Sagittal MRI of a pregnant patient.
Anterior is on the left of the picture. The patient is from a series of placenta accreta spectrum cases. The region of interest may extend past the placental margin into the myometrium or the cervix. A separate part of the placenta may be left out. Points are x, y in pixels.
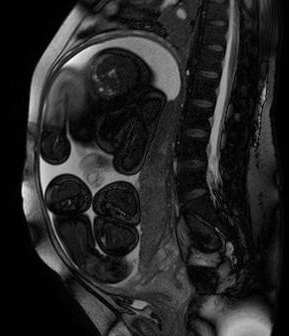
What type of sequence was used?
Balanced SSFP.
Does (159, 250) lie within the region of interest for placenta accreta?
Yes, it lies within the region.
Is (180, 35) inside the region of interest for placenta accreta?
No.